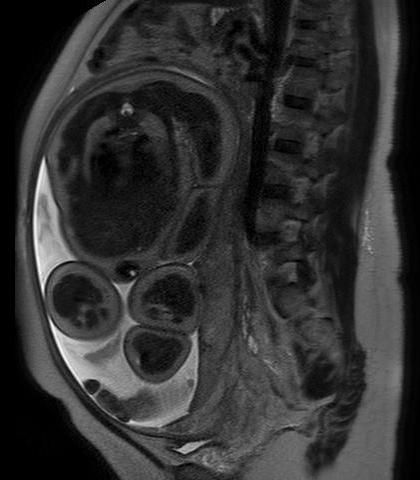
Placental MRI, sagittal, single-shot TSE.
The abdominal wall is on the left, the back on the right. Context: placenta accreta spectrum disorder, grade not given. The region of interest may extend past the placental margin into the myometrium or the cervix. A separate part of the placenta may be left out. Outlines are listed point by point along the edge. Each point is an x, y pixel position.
Region of interest for placenta accreta: outline 232,182 240,185 235,236 239,365 223,412 210,428 193,439 171,437 160,431 192,414 198,392 205,310 198,262 212,246.
The region is at most about 15% as thick as it is long.